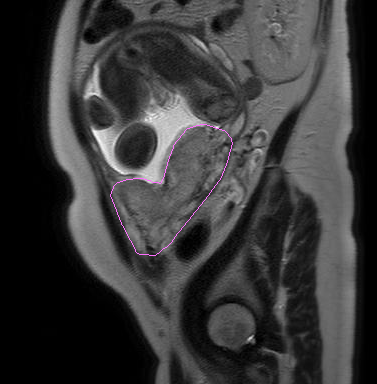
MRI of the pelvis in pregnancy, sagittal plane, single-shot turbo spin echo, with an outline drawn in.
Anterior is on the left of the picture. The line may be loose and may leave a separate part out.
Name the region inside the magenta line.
The region of interest for placenta accreta. It takes up about 5% of the picture's area. It is at most about 40% as thick as it is long.